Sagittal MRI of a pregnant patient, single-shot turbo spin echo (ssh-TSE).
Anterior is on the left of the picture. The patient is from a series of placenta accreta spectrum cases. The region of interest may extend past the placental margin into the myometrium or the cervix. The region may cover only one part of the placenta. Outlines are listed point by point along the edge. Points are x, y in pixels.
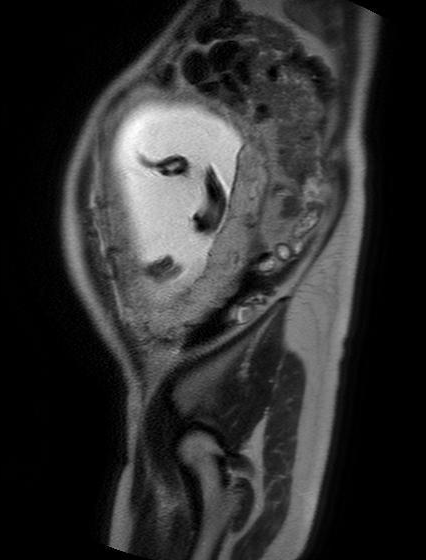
The placental region of interest spans about 35% of the picture's height. It takes up about 3% of the picture's area.
Position of the placental region of interest: outline (257, 138) (264, 149) (267, 180) (255, 230) (233, 293) (200, 321) (188, 325) (180, 338) (152, 335) (136, 317) (135, 308) (170, 303) (179, 291) (192, 287) (204, 274) (211, 245) (228, 217) (239, 152) (246, 141).